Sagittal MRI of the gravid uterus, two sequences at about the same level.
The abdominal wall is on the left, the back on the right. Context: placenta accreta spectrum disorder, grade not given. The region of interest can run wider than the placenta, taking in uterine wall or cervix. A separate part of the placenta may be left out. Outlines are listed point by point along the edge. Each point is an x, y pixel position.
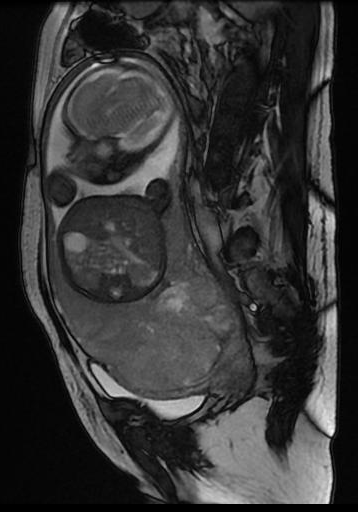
Image 1, balanced SSFP: placental region of interest, outline (174, 160) (183, 171) (192, 235) (243, 319) (253, 384) (242, 395) (140, 398) (83, 349) (54, 302) (47, 210) (61, 272) (75, 295) (132, 305) (162, 283) (168, 263) (164, 213) (174, 192) (168, 168).
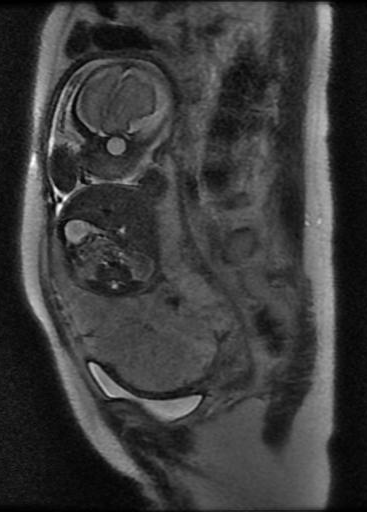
Image 2, single-shot turbo spin echo: region of interest, outline (173, 143) (188, 225) (238, 311) (252, 351) (245, 382) (233, 388) (133, 392) (76, 339) (53, 282) (50, 226) (65, 273) (82, 291) (130, 301) (162, 289) (159, 210) (170, 188) (165, 157).